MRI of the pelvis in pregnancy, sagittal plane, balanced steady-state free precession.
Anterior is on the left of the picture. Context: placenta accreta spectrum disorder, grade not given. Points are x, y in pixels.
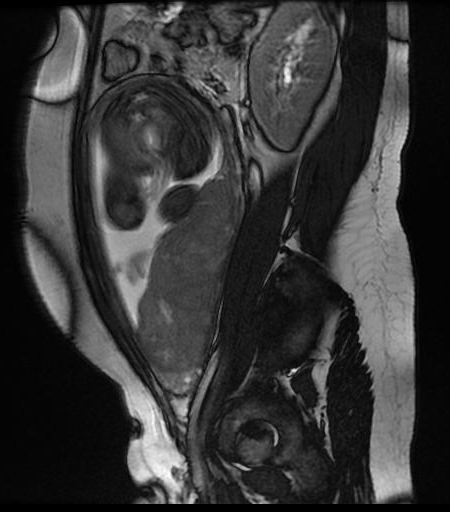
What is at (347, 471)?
Gluteal muscle.
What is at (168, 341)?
Placenta.
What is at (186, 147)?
Fetal brain.
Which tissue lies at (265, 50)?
Maternal kidney.
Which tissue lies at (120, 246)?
Amniotic fluid.